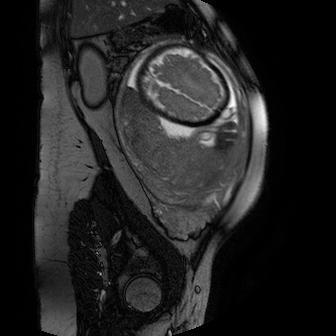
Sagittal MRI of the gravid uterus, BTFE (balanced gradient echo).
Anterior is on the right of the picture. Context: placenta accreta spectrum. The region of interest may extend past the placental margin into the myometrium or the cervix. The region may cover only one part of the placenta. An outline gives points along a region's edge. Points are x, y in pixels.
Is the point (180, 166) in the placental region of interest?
Yes, it is inside.
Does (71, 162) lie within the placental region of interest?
No, it is outside.
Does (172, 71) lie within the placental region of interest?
No, it lies outside the region.
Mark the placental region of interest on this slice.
Placental region of interest: outline 122,83 114,100 114,119 121,148 140,181 165,204 205,205 220,198 241,167 248,144 245,134 240,131 230,150 200,147 189,139 171,140 143,110 135,92.